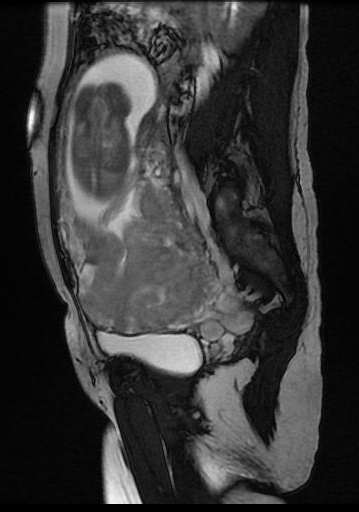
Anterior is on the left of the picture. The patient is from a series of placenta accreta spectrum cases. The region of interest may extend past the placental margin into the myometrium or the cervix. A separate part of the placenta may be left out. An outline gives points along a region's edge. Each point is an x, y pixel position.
MRI of the pelvis in pregnancy, sagittal plane, balanced SSFP.
Placenta accreta region of interest: outline 152,181 169,188 196,227 214,276 254,311 249,336 234,354 212,357 185,332 113,331 90,321 79,305 63,220 82,220 97,233 113,235 120,265 127,223 141,216 137,199.
- The region takes up about 10% of the picture's area.